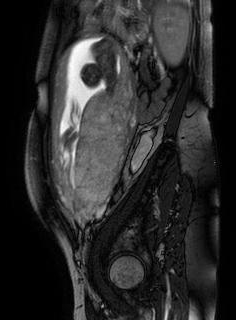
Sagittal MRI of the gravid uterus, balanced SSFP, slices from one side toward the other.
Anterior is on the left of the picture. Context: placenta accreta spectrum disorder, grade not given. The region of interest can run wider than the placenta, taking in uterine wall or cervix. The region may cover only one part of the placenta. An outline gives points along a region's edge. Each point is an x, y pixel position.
Image 1: placenta accreta region of interest, outline 124,74 134,79 136,121 105,212 83,229 57,199 59,190 72,190 77,182 82,116 89,102 101,93 110,97.
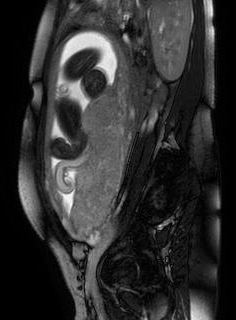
Image 2: region of interest, outline 113,86 139,101 128,167 111,219 90,238 78,237 67,229 63,219 72,216 79,172 92,159 83,118 89,104.
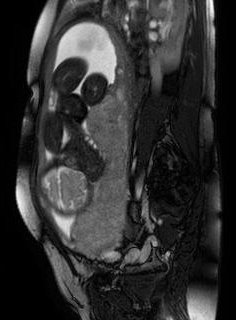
Image 3: region of interest, outline 116,82 131,103 128,200 117,245 99,257 89,258 72,248 72,236 76,221 92,204 96,185 106,169 106,156 89,129 87,117.
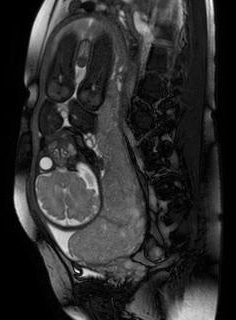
Image 4: region of interest, outline 113,80 118,85 121,126 146,200 145,237 133,256 86,268 75,262 69,243 102,214 102,179 111,160 97,142 99,110.
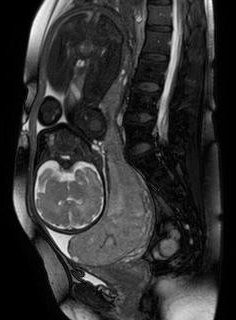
Image 5: region of interest, outline 117,80 121,81 121,99 116,122 123,157 141,175 155,207 153,233 142,257 148,262 150,276 147,285 139,290 116,285 86,269 69,251 74,237 100,223 109,205 109,125 103,101.
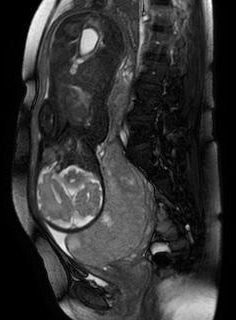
Image 6: region of interest, outline 131,57 135,58 133,89 120,140 123,151 145,175 152,191 154,227 147,245 132,261 149,262 150,278 144,288 130,287 81,262 66,243 66,235 93,228 108,204 108,183 101,159 112,132 111,99 116,77.
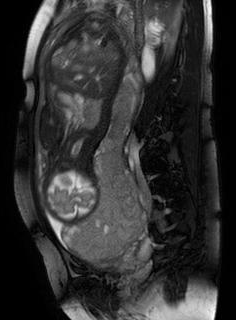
Image 7: region of interest, outline 133,56 141,97 123,154 137,186 150,248 149,258 136,271 118,273 74,256 62,234 65,226 79,226 90,220 100,203 103,186 94,160 111,128 112,110.
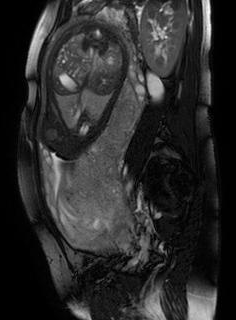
Image 8: region of interest, outline 135,64 139,64 145,79 145,98 124,151 121,180 134,215 136,248 132,253 103,257 81,251 65,240 54,216 66,167 78,163 101,139.
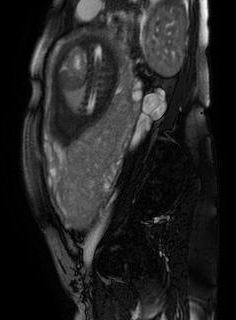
Image 9: region of interest, outline 122,53 139,83 138,117 111,194 96,223 79,234 59,219 47,191 42,134 47,129 53,142 64,148 107,116 120,80.
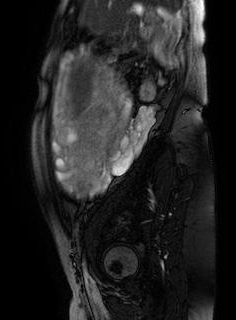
Image 10: region of interest, outline 63,56 64,105 70,120 89,107 95,72 105,62 122,73 127,89 126,132 111,179 98,198 75,197 58,182 51,159 51,120.